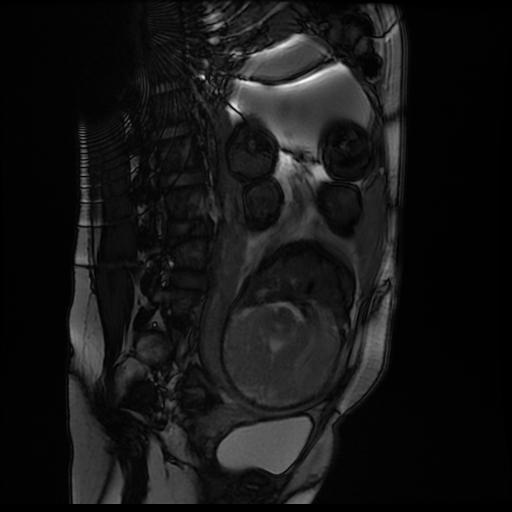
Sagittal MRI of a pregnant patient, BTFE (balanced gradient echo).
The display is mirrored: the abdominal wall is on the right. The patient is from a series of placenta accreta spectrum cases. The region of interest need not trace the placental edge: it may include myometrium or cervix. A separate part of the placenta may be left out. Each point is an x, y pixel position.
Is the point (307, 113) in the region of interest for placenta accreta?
No, it is outside.
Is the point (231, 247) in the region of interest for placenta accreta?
Yes.